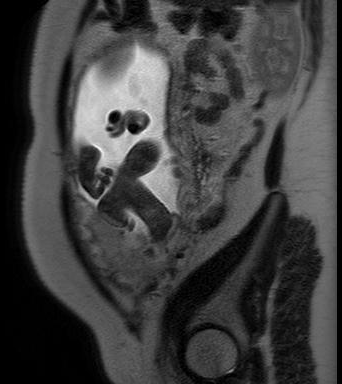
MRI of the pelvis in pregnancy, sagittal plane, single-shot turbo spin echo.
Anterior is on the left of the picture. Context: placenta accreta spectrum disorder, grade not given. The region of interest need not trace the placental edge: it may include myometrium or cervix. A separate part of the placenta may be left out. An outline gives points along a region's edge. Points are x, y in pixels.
{"placenta accreta region of interest": "outline 181,123 193,137 198,164 198,212 194,235 179,266 167,279 139,289 123,288 105,278 88,248 73,209 76,194 91,211 126,232 144,255 157,257 181,224 180,160 168,138"}
From top to bottom the region covers roughly 45% of the picture. It fills about 5% of the picture.